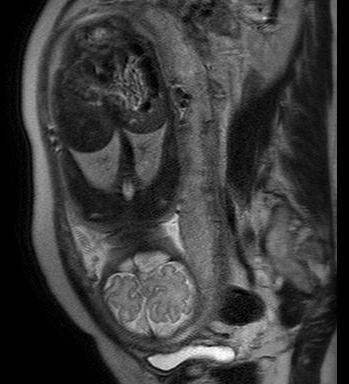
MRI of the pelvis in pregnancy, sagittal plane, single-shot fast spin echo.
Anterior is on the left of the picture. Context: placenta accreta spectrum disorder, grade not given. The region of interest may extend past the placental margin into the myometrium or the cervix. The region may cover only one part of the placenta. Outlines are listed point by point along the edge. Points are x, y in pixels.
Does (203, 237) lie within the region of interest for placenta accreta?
Yes, it lies within the region.
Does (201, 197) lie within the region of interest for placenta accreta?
Yes.
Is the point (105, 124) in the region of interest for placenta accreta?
No, it is outside.
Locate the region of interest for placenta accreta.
Region of interest for placenta accreta: outline (172, 37) (193, 48) (201, 61) (207, 73) (214, 116) (224, 282) (204, 326) (197, 325) (205, 309) (206, 295) (179, 226) (187, 166) (185, 113) (194, 95) (184, 90) (166, 67) (164, 46).